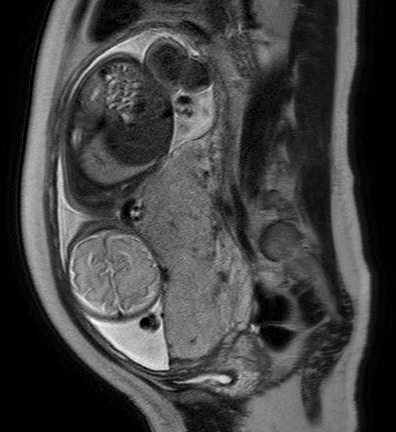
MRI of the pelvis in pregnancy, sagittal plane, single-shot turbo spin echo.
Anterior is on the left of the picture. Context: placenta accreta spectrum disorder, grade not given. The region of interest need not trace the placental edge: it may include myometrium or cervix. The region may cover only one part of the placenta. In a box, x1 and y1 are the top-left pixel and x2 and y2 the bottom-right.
Placenta accreta region of interest: box x1=141 y1=127 x2=250 y2=374.
The region spans about 55% of the picture's height. It fills about 10% of the picture.